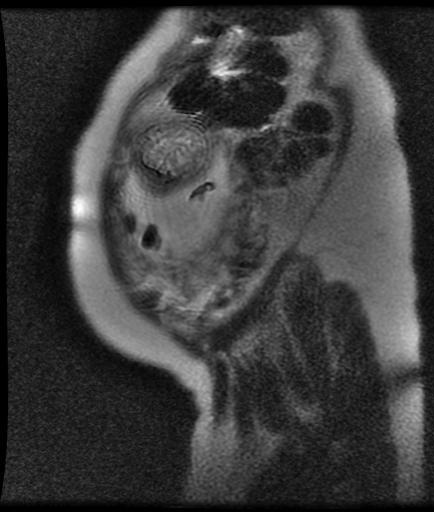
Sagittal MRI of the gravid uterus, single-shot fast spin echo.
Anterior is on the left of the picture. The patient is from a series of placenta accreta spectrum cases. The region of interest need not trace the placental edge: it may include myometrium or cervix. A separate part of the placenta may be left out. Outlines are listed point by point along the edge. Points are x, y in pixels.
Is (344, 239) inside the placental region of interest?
No, it lies outside the region.
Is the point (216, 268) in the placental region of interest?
Yes, it lies within the region.
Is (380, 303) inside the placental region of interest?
No.
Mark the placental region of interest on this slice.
Placental region of interest: outline 240,166 255,194 260,230 241,278 206,313 176,310 137,291 121,257 113,210 143,251 173,263 200,249 223,221 230,183.